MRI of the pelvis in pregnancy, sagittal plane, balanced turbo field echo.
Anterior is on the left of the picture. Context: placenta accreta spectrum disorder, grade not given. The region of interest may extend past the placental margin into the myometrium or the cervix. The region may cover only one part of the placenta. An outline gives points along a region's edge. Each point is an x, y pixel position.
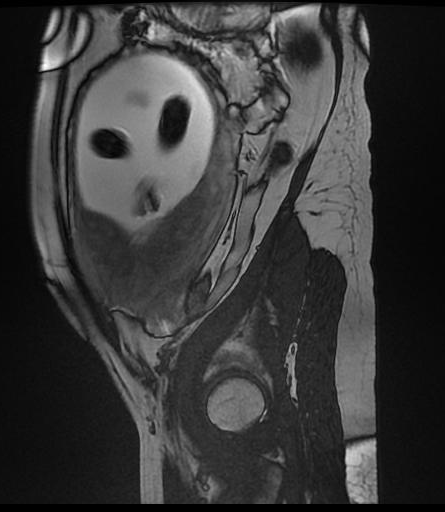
Position of the region of interest for placenta accreta: outline (221, 143) (236, 170) (237, 191) (210, 256) (194, 278) (180, 325) (175, 332) (158, 334) (149, 332) (122, 307) (105, 310) (91, 296) (81, 270) (80, 204) (116, 221) (135, 242) (143, 243) (199, 183).
From top to bottom the region covers roughly 35% of the picture. It fills about 6% of the picture.